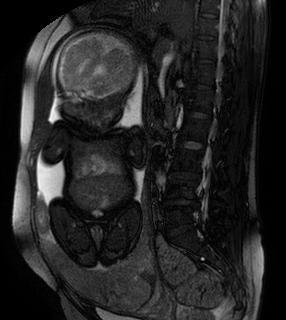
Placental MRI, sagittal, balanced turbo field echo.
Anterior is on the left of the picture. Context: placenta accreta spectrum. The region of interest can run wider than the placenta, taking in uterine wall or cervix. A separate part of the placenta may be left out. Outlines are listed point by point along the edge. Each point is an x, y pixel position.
Position of the placenta accreta region of interest: outline (148, 176) (152, 249) (157, 271) (171, 292) (170, 309) (157, 315) (120, 314) (76, 295) (42, 257) (31, 227) (33, 205) (37, 196) (44, 202) (49, 234) (74, 263) (89, 271) (107, 273) (132, 255) (140, 242) (142, 194).
The region fills about 7% of the picture. It spans about 45% of the picture's height.